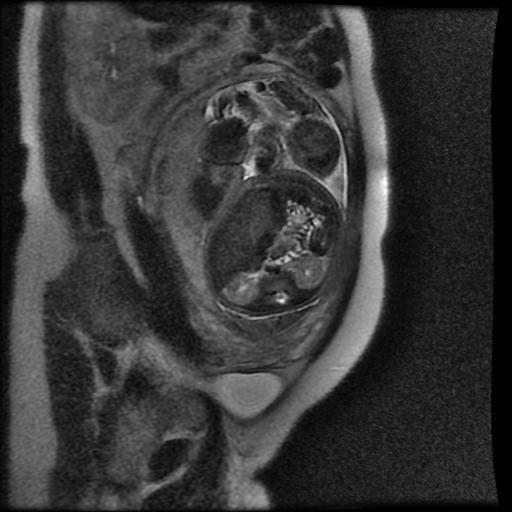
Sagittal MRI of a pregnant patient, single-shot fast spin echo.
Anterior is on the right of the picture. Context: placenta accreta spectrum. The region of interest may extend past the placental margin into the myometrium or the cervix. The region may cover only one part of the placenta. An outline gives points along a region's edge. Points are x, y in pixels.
{"region of interest for placenta accreta": "outline 260,60 213,81 183,101 154,140 145,200 208,364 234,371 275,364 294,349 310,324 309,312 258,322 236,319 213,301 201,274 200,217 190,178 203,108 208,97 221,88 277,73 286,66"}
From top to bottom the region covers roughly 60% of the picture. At its thickest the region measures about 15% of its long extent.